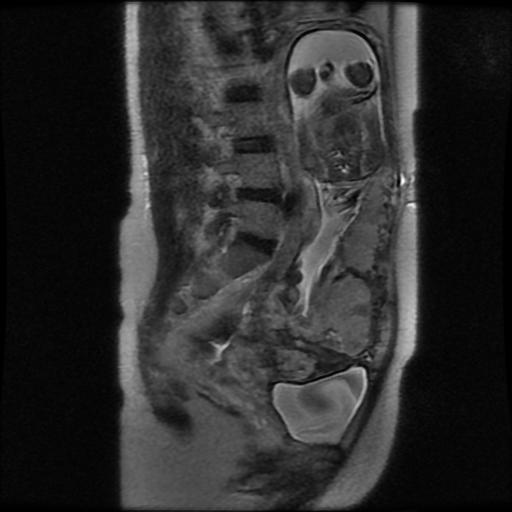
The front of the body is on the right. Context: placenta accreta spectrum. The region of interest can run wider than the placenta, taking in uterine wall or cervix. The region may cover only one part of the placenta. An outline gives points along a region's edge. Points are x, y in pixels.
Sagittal MRI of the gravid uterus, single-shot fast spin echo.
Measurements: The placenta accreta region of interest fills about 8% of the picture. It spans about 55% of the picture's height.
Position of the placenta accreta region of interest: outline (283, 112) (278, 147) (288, 182) (287, 220) (244, 321) (225, 352) (228, 375) (249, 389) (261, 390) (349, 367) (372, 354) (387, 314) (388, 249) (396, 186) (384, 169) (365, 191) (307, 314) (298, 312) (299, 275) (293, 260) (318, 228) (320, 211) (317, 189) (298, 159) (292, 124).